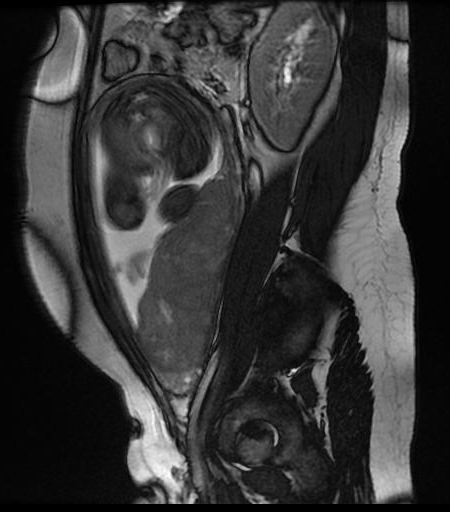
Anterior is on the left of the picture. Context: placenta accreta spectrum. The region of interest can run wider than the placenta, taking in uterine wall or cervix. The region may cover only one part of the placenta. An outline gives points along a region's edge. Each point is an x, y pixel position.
Placental MRI, sagittal, balanced SSFP.
The region of interest for placenta accreta is at most about 30% as thick as it is long.
Position of the region of interest for placenta accreta: outline (227, 168) (240, 170) (245, 211) (200, 378) (191, 392) (178, 396) (153, 375) (138, 346) (140, 302) (162, 239).